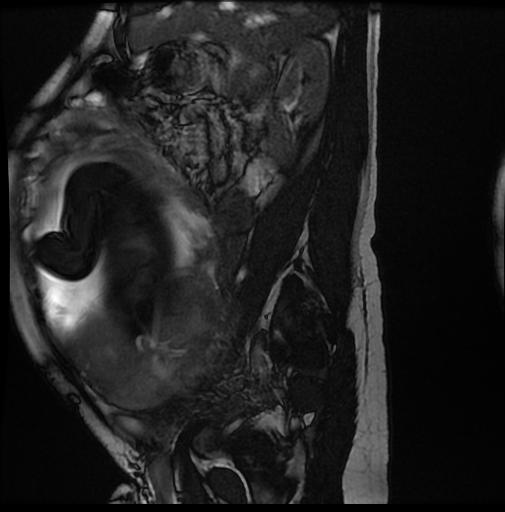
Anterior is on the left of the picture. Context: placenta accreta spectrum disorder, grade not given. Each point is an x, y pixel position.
MRI of the pelvis in pregnancy, sagittal plane, balanced SSFP.
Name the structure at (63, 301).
Amniotic fluid.
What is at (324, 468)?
Gluteal muscle.
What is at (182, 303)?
Placenta.
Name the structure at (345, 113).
Paraspinal muscle.
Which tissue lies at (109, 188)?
Fetal limb.